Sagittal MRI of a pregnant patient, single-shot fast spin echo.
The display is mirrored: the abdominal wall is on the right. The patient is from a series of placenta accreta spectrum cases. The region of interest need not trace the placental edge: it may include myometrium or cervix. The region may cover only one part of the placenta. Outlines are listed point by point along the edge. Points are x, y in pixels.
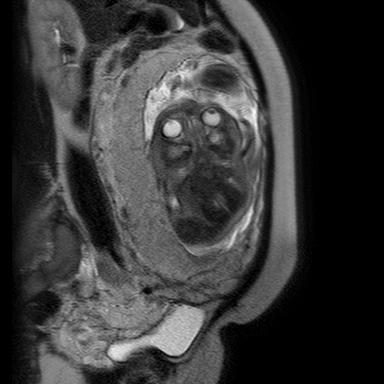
- The region of interest for placenta accreta spans about 65% of the picture's height.
- At its thickest the region measures about 25% of its long extent.
Region of interest for placenta accreta: outline (187, 46) (157, 49) (110, 82) (97, 97) (92, 146) (128, 269) (160, 300) (201, 304) (228, 292) (245, 273) (255, 240) (252, 226) (230, 253) (194, 255) (173, 235) (151, 180) (140, 135) (143, 98) (161, 75) (203, 52).